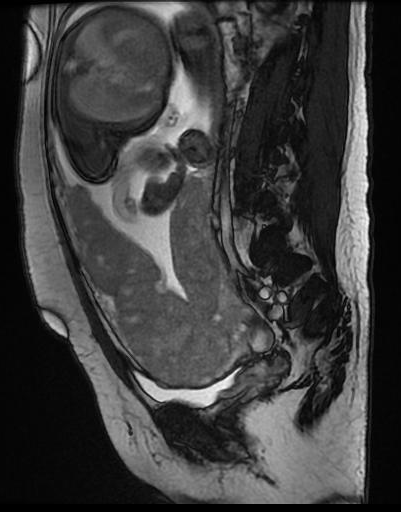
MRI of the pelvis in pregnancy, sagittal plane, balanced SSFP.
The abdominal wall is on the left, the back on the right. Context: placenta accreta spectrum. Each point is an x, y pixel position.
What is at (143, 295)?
Placenta.
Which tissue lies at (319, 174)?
Paraspinal muscle.
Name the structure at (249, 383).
Cervix.
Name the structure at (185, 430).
Pubic bone.
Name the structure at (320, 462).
Subcutaneous fat.